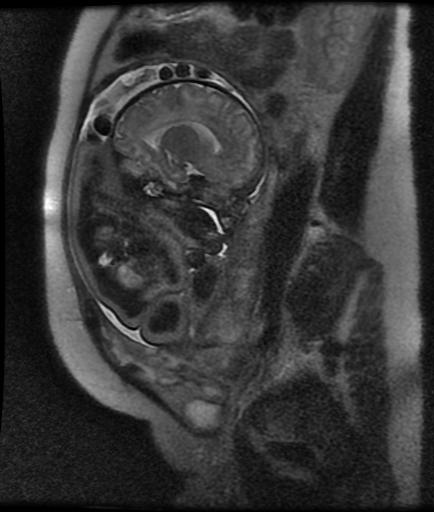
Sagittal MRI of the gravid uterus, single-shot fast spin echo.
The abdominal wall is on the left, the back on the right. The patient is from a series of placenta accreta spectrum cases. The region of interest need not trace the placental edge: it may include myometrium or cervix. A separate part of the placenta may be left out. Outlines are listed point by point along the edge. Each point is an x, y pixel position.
Position of the placenta accreta region of interest: outline (274, 159) (253, 335) (239, 375) (226, 395) (208, 396) (123, 366) (105, 342) (97, 314) (131, 341) (150, 348) (188, 350) (195, 346) (217, 314) (231, 234) (260, 192) (269, 161).
Measurements: At its thickest the region measures about 20% of its long extent. It takes up about 5% of the picture's area.